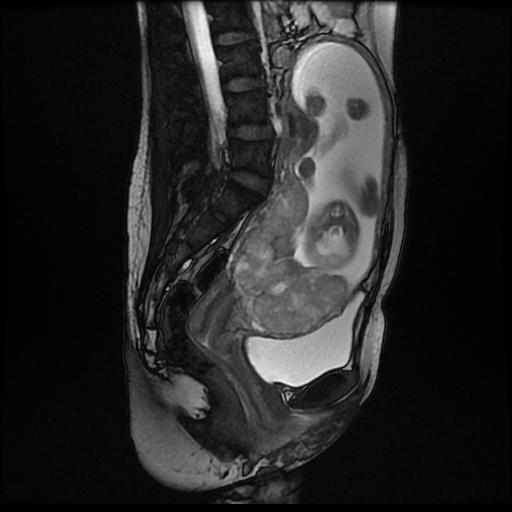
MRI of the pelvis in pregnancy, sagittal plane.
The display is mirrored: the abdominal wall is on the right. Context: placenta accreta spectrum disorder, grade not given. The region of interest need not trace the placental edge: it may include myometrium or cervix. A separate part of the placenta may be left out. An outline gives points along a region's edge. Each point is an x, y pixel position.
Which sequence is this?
Balanced turbo field echo.
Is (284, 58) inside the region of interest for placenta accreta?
No, it is outside.
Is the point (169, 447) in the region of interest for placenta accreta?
No.
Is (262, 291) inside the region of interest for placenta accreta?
Yes, it lies within the region.
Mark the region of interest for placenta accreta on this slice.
Region of interest for placenta accreta: outline 283,162 227,266 189,314 189,329 206,348 229,349 248,334 310,333 340,314 355,293 344,291 343,275 300,267 292,259 307,191.